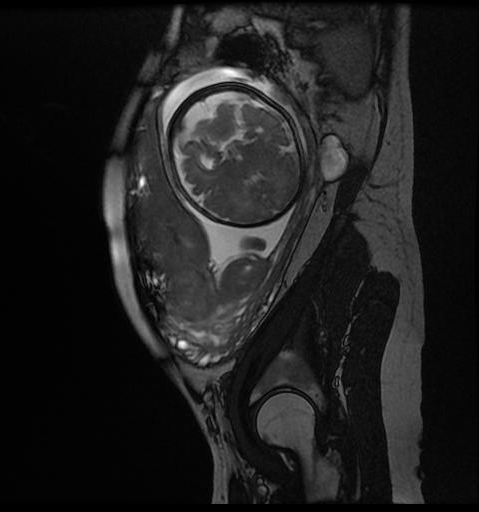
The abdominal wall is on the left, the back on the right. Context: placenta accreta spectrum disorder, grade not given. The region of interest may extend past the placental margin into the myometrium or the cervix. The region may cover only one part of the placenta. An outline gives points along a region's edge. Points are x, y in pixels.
Sagittal MRI of a pregnant patient, balanced steady-state free precession.
- The placenta accreta region of interest spans about 55% of the picture's height.
Placenta accreta region of interest: outline (161, 94) (160, 155) (179, 203) (205, 233) (215, 286) (221, 272) (243, 257) (282, 259) (263, 315) (235, 352) (213, 367) (176, 347) (143, 261) (133, 154) (145, 110).